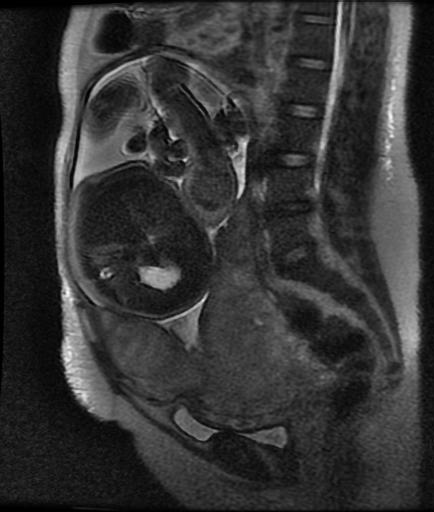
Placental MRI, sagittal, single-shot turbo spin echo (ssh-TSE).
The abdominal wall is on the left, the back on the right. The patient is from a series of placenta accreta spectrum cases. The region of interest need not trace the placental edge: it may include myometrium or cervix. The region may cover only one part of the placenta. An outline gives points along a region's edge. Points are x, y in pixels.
From top to bottom the placental region of interest covers roughly 45% of the picture.
Placental region of interest: outline 251,194 263,284 280,320 337,379 330,406 296,419 239,424 192,402 147,399 127,386 111,362 95,308 141,320 195,353 204,351 202,316 215,288 216,239.